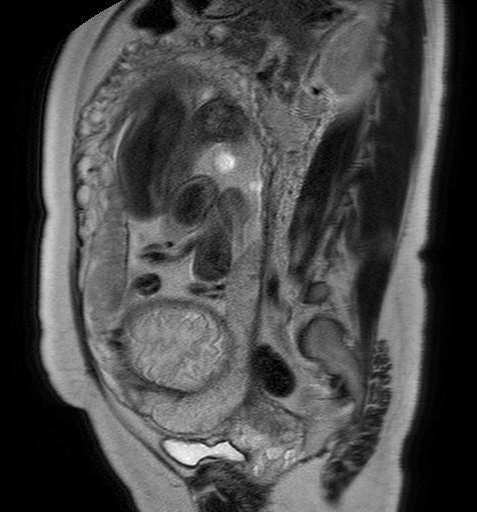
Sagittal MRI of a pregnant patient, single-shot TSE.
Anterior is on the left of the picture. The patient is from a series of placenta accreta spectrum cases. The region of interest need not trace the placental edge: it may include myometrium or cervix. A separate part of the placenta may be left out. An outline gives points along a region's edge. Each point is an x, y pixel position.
- The placental region of interest fills about 7% of the picture.
Position of the placental region of interest: outline (110, 170) (125, 228) (125, 266) (111, 338) (116, 360) (131, 382) (185, 397) (206, 391) (228, 369) (232, 339) (229, 280) (237, 256) (264, 241) (255, 272) (247, 382) (252, 392) (284, 411) (265, 442) (242, 447) (223, 433) (193, 440) (160, 429) (119, 397) (92, 361) (77, 277) (80, 234).